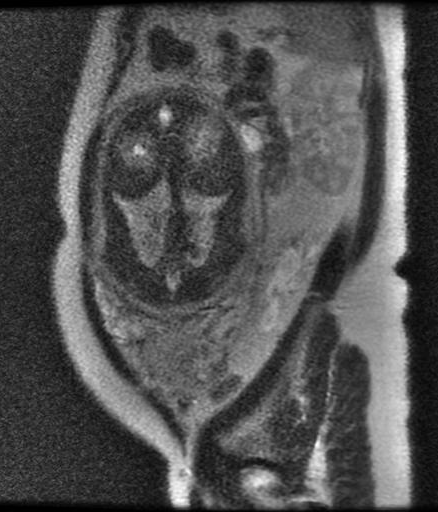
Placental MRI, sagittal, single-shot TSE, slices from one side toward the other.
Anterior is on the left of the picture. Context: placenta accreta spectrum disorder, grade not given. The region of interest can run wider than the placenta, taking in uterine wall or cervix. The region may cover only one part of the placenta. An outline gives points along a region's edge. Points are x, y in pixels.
Image 1: placenta accreta region of interest, outline 210,319 227,345 227,359 218,378 205,387 199,390 155,381 134,358 129,328 135,320 158,331 170,331.
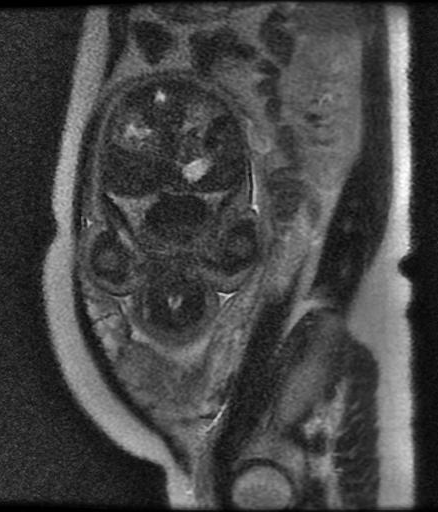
Image 2: region of interest, outline 82,274 109,292 137,343 179,364 206,356 227,317 248,298 248,337 223,405 213,414 173,414 131,388 92,315.
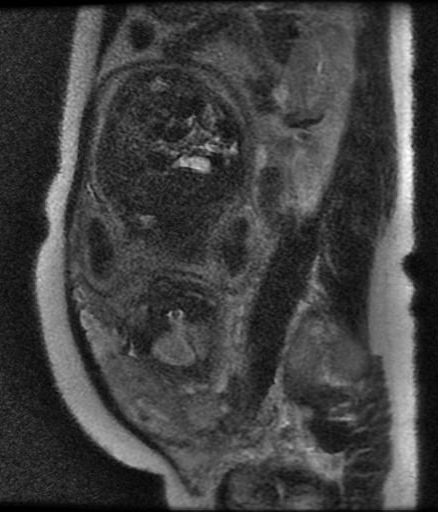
Image 3: region of interest, outline 82,301 123,332 126,349 135,360 170,374 183,392 214,384 226,394 216,440 197,443 153,433 120,409 90,350 78,304.
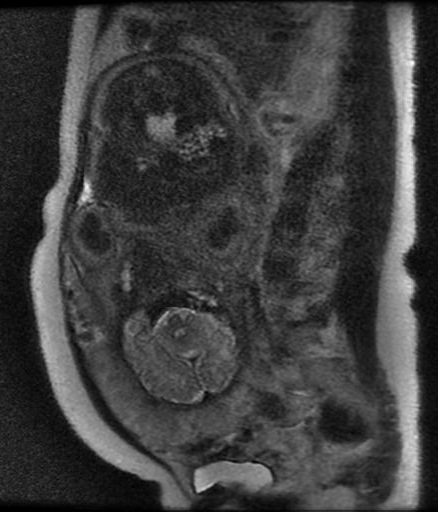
Image 4: region of interest, outline 64,253 70,255 111,336 159,408 196,411 227,401 253,357 262,317 269,322 285,381 311,398 306,425 270,459 183,455 130,432 107,407 82,353 71,315.
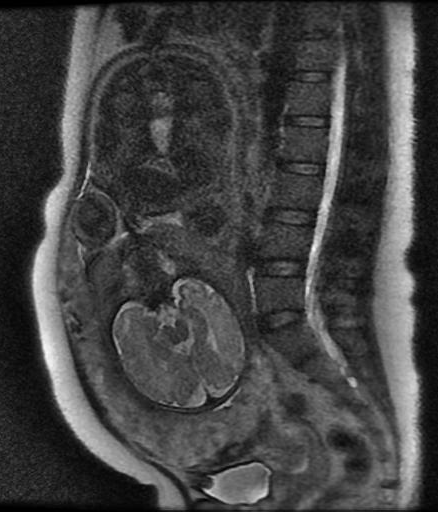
Image 5: region of interest, outline 71,225 105,355 133,401 172,415 215,414 241,389 259,348 275,364 283,408 307,438 301,466 259,457 204,468 175,464 124,434 89,386 64,316 60,269.
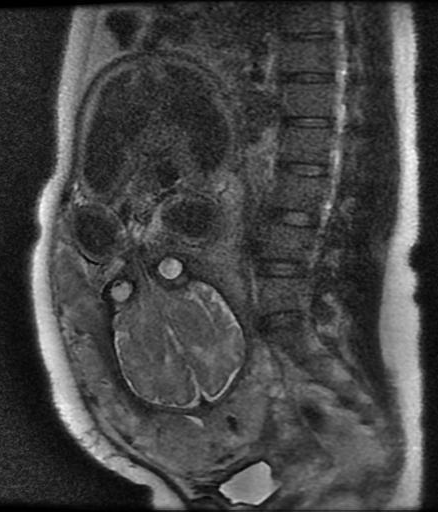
Image 6: region of interest, outline 61,226 100,305 123,388 141,409 195,418 220,411 246,379 253,353 266,343 315,439 309,463 285,475 257,457 192,477 124,440 74,371 56,280.
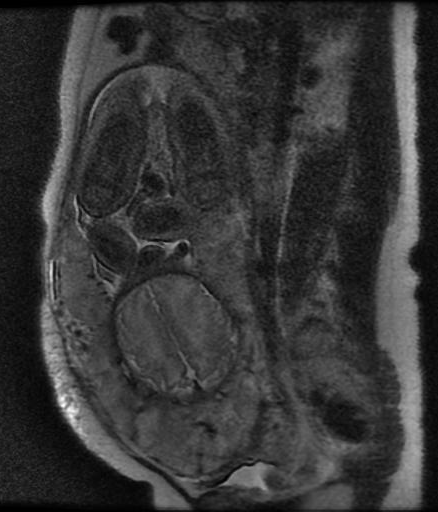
Image 7: region of interest, outline 243,203 250,293 263,329 273,408 258,443 245,454 216,472 186,478 136,446 98,403 55,308 61,245 69,215 86,241 127,384 156,403 197,408 237,377 243,343 237,317 196,248.
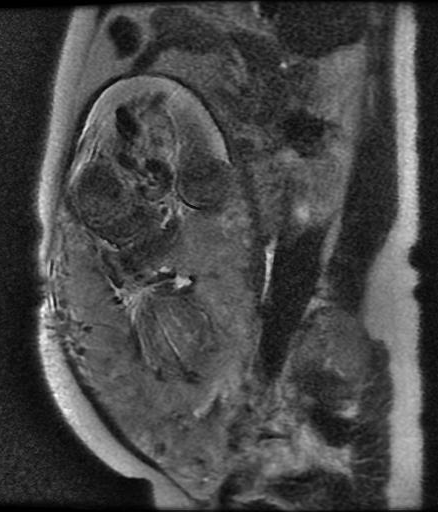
Image 8: region of interest, outline 245,168 258,235 248,368 225,442 205,465 181,477 167,472 154,448 121,425 86,385 55,320 56,232 66,222 89,237 106,284 122,305 127,340 144,367 164,379 198,383 212,372 221,347 217,317 195,281 170,269 170,260 203,217 235,199.
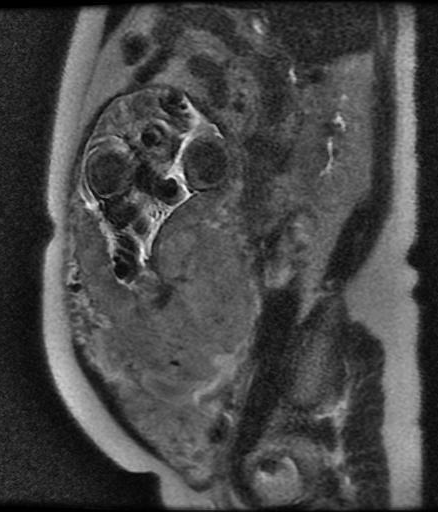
Image 9: region of interest, outline 234,181 261,289 260,336 198,452 178,461 85,350 70,280 75,220 80,203 111,268 131,290 137,277 160,279 158,232 176,205.
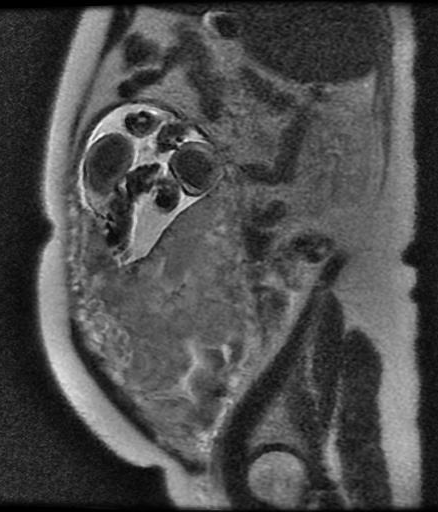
Image 10: region of interest, outline 233,179 258,339 221,417 189,444 158,435 80,331 70,288 74,218 86,214 115,266 135,264 180,215.